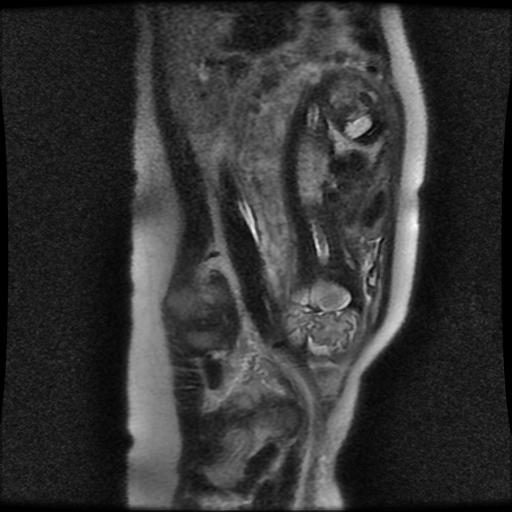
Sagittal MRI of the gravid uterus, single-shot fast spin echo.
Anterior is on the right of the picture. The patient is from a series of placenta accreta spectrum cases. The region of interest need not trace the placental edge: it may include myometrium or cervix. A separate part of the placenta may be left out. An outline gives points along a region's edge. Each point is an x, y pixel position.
- The region of interest for placenta accreta takes up about 3% of the picture's area.
- At its thickest the region measures about 20% of its long extent.
Position of the region of interest for placenta accreta: outline 313,62 278,70 260,80 243,100 235,128 239,168 261,233 263,268 283,313 290,291 290,247 278,164 285,124 298,93 318,72.